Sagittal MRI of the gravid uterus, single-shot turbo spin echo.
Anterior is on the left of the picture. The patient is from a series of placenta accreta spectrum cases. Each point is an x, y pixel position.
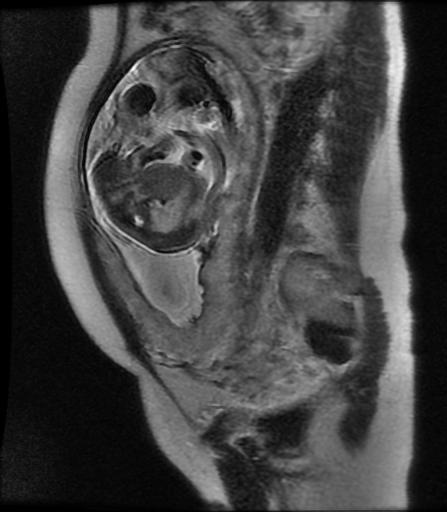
{"paraspinal muscle": "(359, 101)", "iliopsoas muscle": "(297, 122)", "subcutaneous fat": "(375, 219)", "placenta": "(220, 349)", "gluteal muscle": "(359, 386)"}